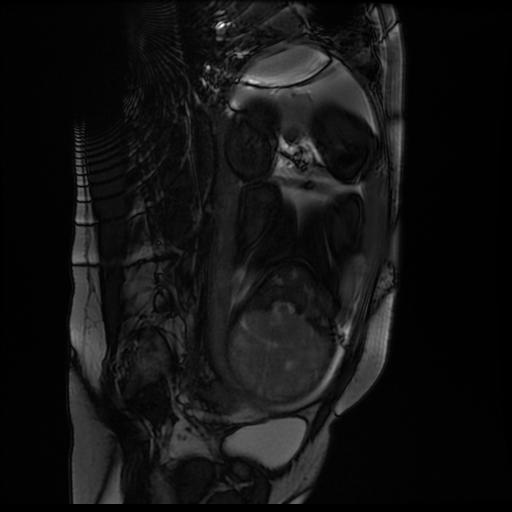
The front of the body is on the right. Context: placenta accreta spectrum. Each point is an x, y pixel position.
Sagittal MRI of a pregnant patient, balanced SSFP.
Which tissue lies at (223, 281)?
Placenta.
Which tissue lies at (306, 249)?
Fetal trunk.
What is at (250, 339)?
Fetal brain.
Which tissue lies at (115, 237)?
Paraspinal muscle.
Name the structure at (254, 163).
Fetal limb.